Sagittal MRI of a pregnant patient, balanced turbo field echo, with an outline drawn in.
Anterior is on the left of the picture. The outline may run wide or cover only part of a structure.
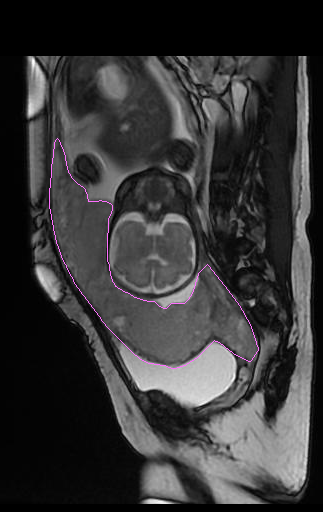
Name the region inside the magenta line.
The placental region of interest. It takes up about 8% of the picture's area. It spans about 45% of the picture's height.